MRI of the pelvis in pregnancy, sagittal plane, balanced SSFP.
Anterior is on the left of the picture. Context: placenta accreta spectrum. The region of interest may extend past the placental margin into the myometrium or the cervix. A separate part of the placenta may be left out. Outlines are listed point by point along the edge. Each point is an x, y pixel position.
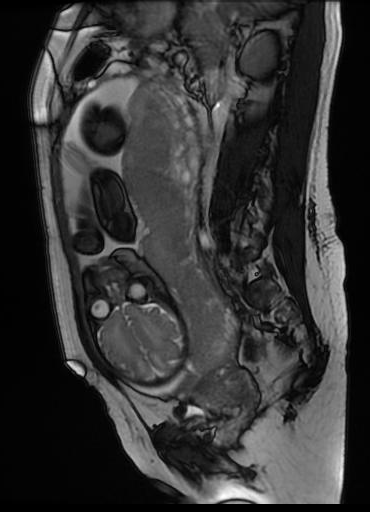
Measurements: From top to bottom the placenta accreta region of interest covers roughly 65% of the picture.
Placenta accreta region of interest: outline 151,77 174,82 189,99 202,139 200,243 230,303 236,357 252,384 250,397 231,411 209,412 173,394 191,355 192,326 176,292 142,251 141,209 126,173 130,98.